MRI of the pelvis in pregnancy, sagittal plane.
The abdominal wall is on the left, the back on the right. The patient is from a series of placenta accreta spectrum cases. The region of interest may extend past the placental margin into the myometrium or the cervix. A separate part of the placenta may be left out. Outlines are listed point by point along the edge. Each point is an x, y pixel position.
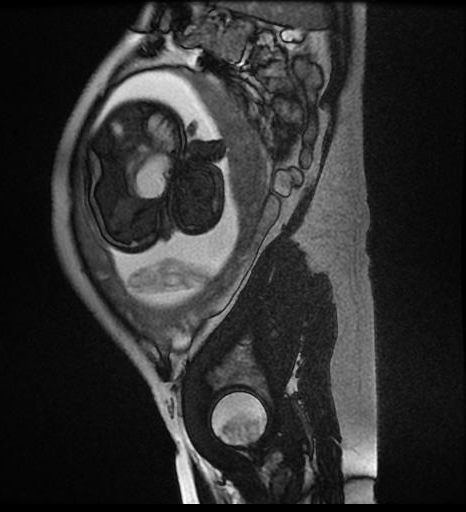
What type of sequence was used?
Balanced steady-state free precession.
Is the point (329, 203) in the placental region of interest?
No.
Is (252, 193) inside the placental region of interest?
Yes, it lies within the region.
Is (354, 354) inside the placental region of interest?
No, it is outside.
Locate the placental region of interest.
Placental region of interest: outline 191,71 222,85 263,144 270,158 269,196 279,199 279,213 229,301 221,310 201,321 192,332 184,352 171,347 165,353 130,328 88,265 77,230 75,182 81,156 89,224 111,263 119,286 150,310 178,310 194,302 233,256 240,236 240,220 220,132 203,98 182,73.